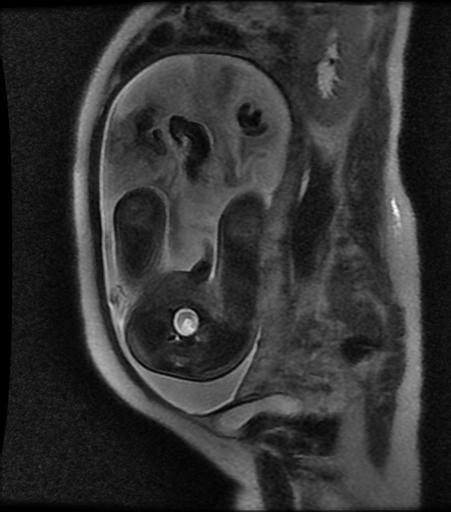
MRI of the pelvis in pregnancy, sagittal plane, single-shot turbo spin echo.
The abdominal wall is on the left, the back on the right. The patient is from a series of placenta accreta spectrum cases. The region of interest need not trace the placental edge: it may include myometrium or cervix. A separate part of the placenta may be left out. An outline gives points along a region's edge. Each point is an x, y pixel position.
The region of interest for placenta accreta takes up about 3% of the picture's area.
Region of interest for placenta accreta: outline (298, 121) (298, 179) (283, 223) (291, 303) (288, 345) (262, 387) (241, 399) (261, 339) (259, 247) (263, 223) (285, 173) (294, 123).